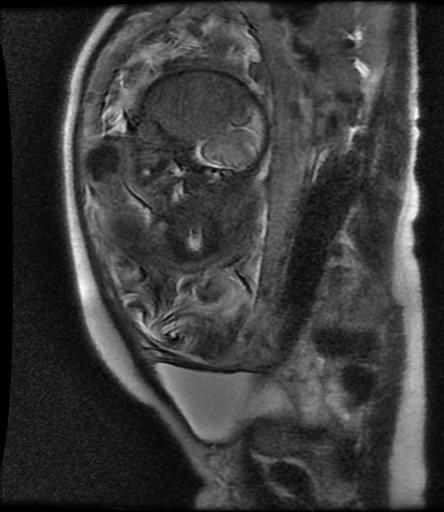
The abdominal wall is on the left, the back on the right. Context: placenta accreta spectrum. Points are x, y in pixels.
Placental MRI, sagittal, single-shot fast spin echo.
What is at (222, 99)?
Fetal brain.
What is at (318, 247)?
Iliopsoas muscle.
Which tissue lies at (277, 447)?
Pubic bone.
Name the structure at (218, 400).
Maternal bladder.
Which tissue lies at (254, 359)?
Myometrium.